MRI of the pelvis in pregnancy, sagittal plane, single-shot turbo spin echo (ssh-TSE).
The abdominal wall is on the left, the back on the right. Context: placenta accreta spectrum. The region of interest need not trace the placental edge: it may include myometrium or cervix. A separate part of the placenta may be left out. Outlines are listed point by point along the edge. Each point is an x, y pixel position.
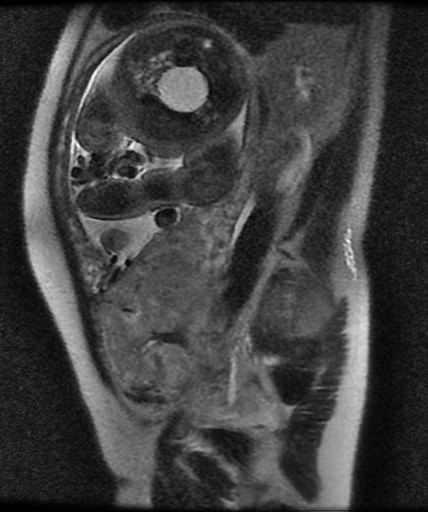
Region of interest for placenta accreta: outline 161,237 188,241 210,257 221,296 221,337 209,373 193,391 149,401 121,389 103,361 96,313 100,295.
Measurements: The region spans about 30% of the picture's height. It is at most about 75% as thick as it is long.